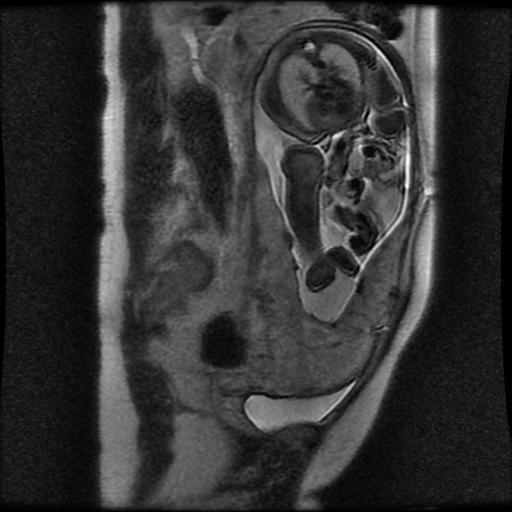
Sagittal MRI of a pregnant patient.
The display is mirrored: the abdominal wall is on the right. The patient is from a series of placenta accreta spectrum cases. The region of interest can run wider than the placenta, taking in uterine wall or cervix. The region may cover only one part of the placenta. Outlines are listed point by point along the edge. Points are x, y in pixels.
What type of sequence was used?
Single-shot turbo spin echo.
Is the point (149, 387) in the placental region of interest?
No, it lies outside the region.
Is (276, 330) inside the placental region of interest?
Yes, it is inside.
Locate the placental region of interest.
Placental region of interest: outline (255, 156) (244, 350) (237, 373) (212, 374) (224, 400) (250, 392) (273, 397) (335, 392) (355, 376) (376, 345) (400, 277) (408, 217) (370, 256) (345, 314) (331, 324) (319, 324) (298, 303) (294, 260) (278, 207).